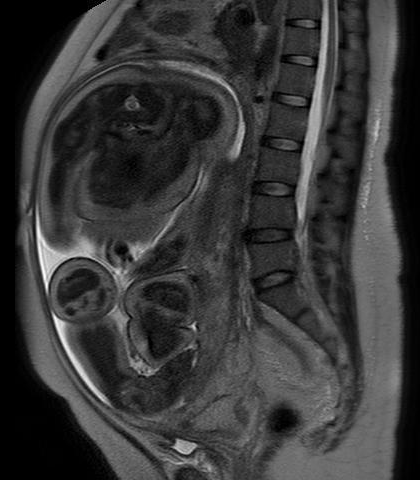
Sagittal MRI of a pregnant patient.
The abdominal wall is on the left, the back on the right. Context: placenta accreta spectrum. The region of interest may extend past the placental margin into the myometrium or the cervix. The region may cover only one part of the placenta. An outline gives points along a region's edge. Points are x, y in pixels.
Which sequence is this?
Single-shot fast spin echo.
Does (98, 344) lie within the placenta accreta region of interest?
No, it lies outside the region.
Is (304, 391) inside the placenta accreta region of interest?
No.
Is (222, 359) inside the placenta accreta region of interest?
Yes.
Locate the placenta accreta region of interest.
Placenta accreta region of interest: outline (247, 158) (236, 259) (251, 366) (245, 384) (259, 390) (261, 414) (254, 440) (227, 448) (163, 428) (189, 396) (195, 368) (201, 287) (192, 267) (193, 242) (214, 172) (223, 159) (233, 164).